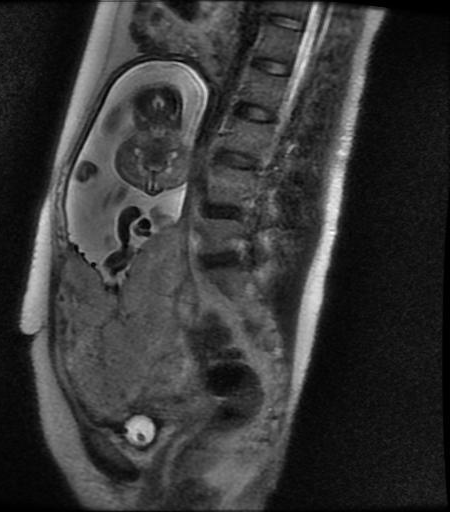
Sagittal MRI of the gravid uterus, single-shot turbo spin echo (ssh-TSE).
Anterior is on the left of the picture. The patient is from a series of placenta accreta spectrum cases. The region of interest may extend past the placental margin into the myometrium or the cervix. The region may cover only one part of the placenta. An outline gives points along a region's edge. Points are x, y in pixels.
{"placenta accreta region of interest": "outline (187, 216) (188, 275) (196, 294) (190, 358) (206, 400) (203, 418) (190, 427) (148, 415) (94, 421) (64, 372) (60, 346) (55, 283) (69, 238) (104, 286) (118, 294) (145, 245)"}
The region takes up about 10% of the picture's area. At its thickest the region measures about 55% of its long extent.